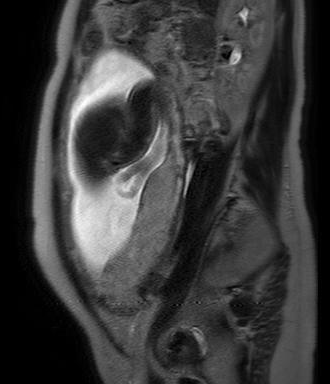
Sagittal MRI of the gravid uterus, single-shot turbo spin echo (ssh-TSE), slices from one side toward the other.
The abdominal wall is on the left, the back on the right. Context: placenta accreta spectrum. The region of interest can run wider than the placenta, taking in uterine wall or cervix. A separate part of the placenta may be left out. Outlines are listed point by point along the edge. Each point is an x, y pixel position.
Image 1: placenta accreta region of interest, outline 166,159 181,160 186,167 173,227 153,276 138,287 142,300 134,308 118,310 100,299 102,273 128,247 143,188.
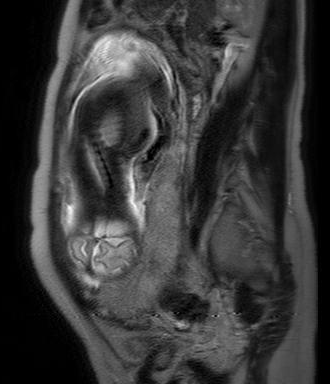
Image 2: region of interest, outline 175,145 184,147 183,238 173,271 143,316 122,320 97,315 88,304 101,285 126,280 138,264 148,228 151,184 160,161.
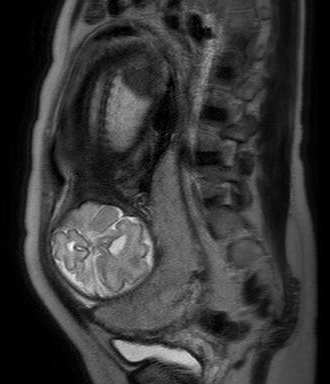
Image 3: region of interest, outline 171,151 179,155 181,191 202,258 205,293 188,323 166,338 131,337 99,323 91,312 133,297 158,273 161,254 153,225 153,179.
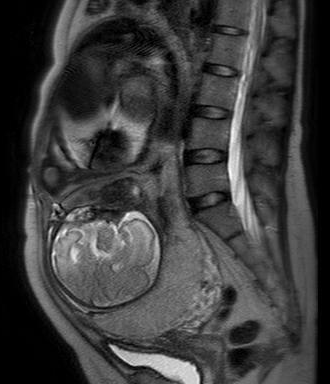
Image 4: region of interest, outline 173,156 186,212 217,261 218,302 206,324 191,333 197,338 214,337 221,344 221,361 209,365 107,338 82,325 77,313 94,317 117,311 158,284 165,263 162,179 165,162.
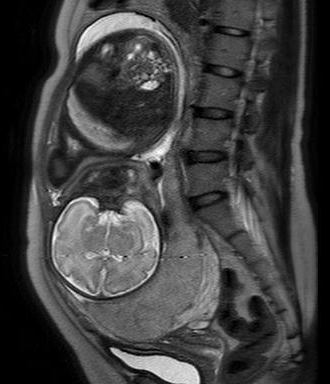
Image 5: region of interest, outline 171,151 176,152 188,213 215,254 216,306 211,319 193,330 224,341 224,352 214,365 109,341 73,311 82,305 112,305 133,298 157,276 168,248 163,181.
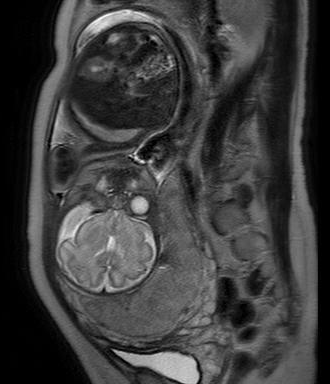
Image 6: region of interest, outline 181,168 218,262 209,319 223,326 229,351 217,359 106,339 80,320 61,282 82,296 104,297 131,293 149,281 163,248 160,190 163,181.
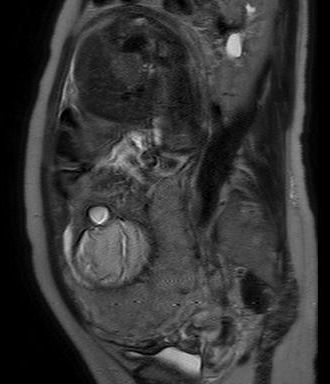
Image 7: region of interest, outline 168,178 188,179 187,215 208,282 208,298 178,329 160,339 144,345 107,340 74,307 63,255 81,287 128,289 144,282 155,271 160,254 153,196.
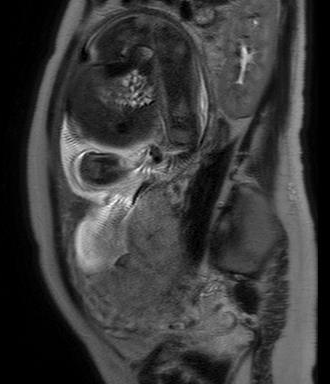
Image 8: region of interest, outline 153,187 165,188 180,224 187,267 181,303 170,321 143,327 107,323 83,305 77,284 84,276 119,272 118,260 130,249 137,205.
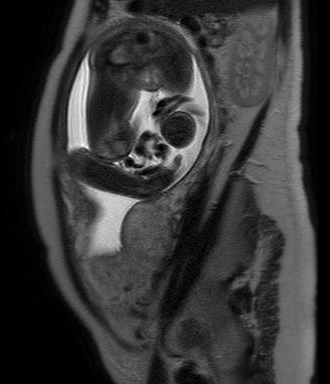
Image 9: region of interest, outline 159,197 175,201 181,211 167,268 153,305 122,308 97,292 80,270 80,261 120,255 129,211 138,202.